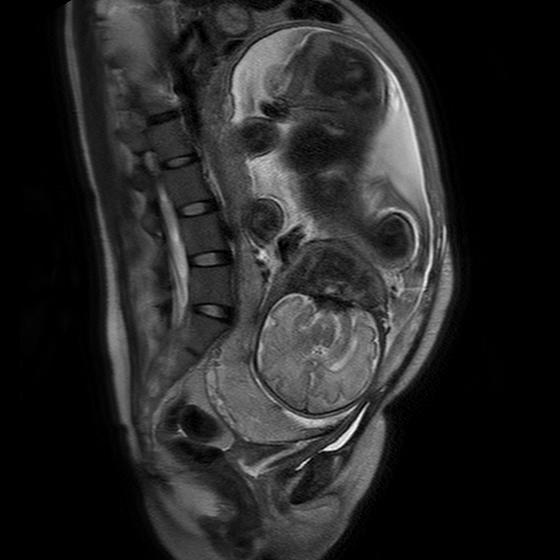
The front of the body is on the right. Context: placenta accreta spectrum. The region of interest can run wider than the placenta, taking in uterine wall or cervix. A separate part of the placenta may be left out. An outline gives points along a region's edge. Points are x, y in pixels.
Sagittal MRI of a pregnant patient, single-shot fast spin echo.
Position of the placental region of interest: outline (228, 134) (219, 159) (220, 181) (229, 206) (241, 268) (235, 314) (207, 362) (207, 390) (220, 418) (237, 430) (229, 448) (231, 453) (242, 472) (254, 478) (288, 466) (324, 442) (364, 400) (381, 390) (409, 346) (424, 309) (426, 288) (414, 316) (350, 414) (329, 431) (305, 431) (278, 413) (254, 368) (253, 336) (263, 298) (263, 275) (251, 246) (250, 175).
Measurements: From top to bottom the region covers roughly 60% of the picture. It fills about 5% of the picture.